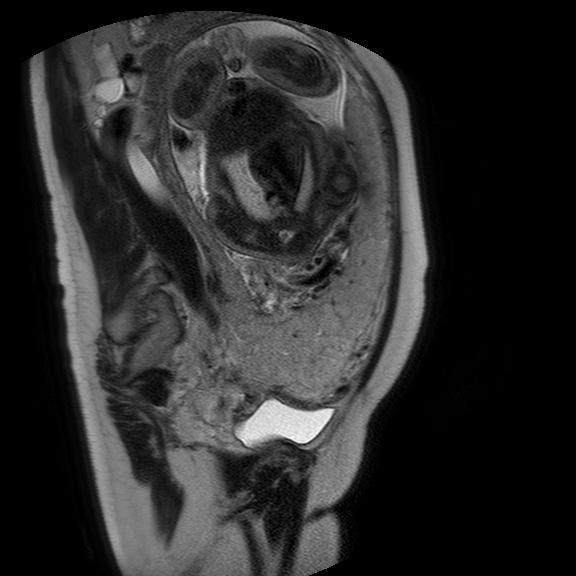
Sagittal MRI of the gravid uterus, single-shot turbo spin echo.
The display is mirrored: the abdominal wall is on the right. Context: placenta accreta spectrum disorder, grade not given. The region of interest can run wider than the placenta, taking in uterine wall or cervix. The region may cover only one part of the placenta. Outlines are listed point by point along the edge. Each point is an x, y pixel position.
Position of the region of interest for placenta accreta: outline 358,75 349,75 348,128 362,201 347,261 330,285 293,312 263,311 195,213 216,287 223,359 252,394 270,391 303,406 324,402 347,388 373,351 391,290 393,167 384,119.
The region takes up about 7% of the picture's area.